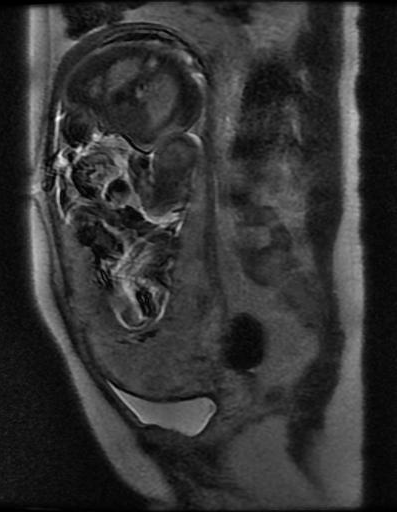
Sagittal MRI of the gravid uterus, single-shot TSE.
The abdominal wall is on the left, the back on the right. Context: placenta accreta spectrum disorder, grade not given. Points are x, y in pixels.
Paraspinal muscle: (321, 140).
Rectum or sigmoid colon: (247, 344).
Placenta: (162, 349).
Maternal bladder: (195, 417).
Pubic bone: (152, 441).
Gluteal muscle: (262, 468).